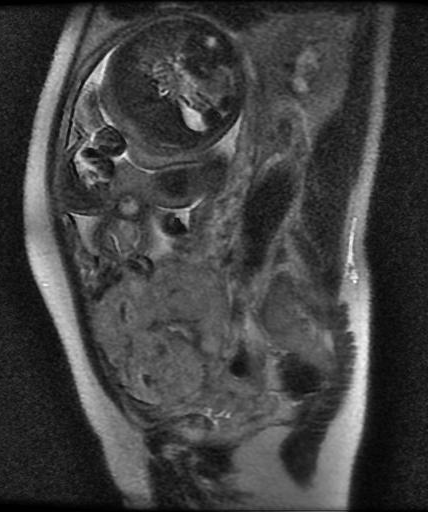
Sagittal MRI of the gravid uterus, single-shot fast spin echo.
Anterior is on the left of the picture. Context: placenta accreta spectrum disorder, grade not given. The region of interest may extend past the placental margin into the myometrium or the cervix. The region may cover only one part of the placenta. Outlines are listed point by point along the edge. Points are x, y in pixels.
Region of interest for placenta accreta: outline 181,251 214,253 235,267 225,372 267,391 261,411 150,416 101,369 87,318 94,305 116,282 155,272.
The region takes up about 9% of the picture's area. It is at most about 65% as thick as it is long.